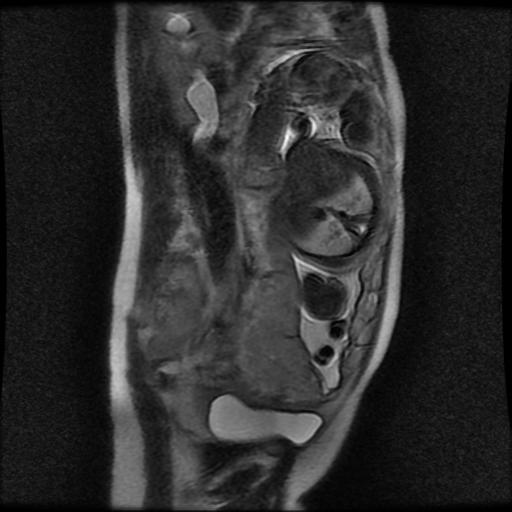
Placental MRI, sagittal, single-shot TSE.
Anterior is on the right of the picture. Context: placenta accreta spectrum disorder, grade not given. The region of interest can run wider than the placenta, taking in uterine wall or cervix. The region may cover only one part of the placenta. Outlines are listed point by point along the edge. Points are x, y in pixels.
- From top to bottom the region of interest for placenta accreta covers roughly 40% of the picture.
- At its thickest the region measures about 35% of its long extent.
Region of interest for placenta accreta: outline 243,204 244,280 234,332 239,381 257,399 321,402 322,389 297,333 292,259 268,240 260,214.